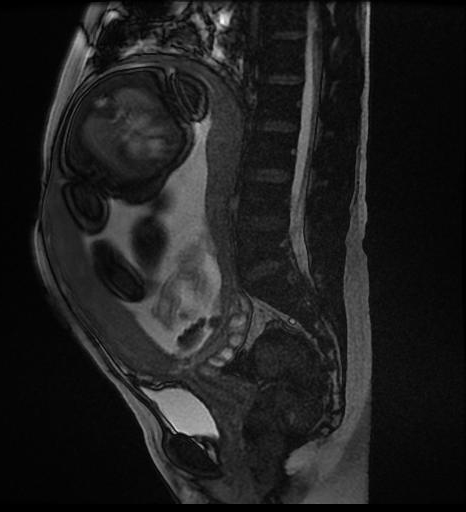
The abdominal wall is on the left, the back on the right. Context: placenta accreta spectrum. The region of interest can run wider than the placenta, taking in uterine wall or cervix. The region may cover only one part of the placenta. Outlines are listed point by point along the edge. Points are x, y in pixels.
Sagittal MRI of a pregnant patient, balanced turbo field echo.
Position of the placenta accreta region of interest: outline 220,85 232,94 241,126 232,229 238,276 250,306 246,333 222,365 229,377 250,385 253,398 241,415 184,383 147,383 122,368 63,295 41,228 45,195 52,182 77,227 85,262 138,332 177,358 192,354 206,342 220,317 221,277 206,203 207,142.
From top to bottom the region covers roughly 65% of the picture.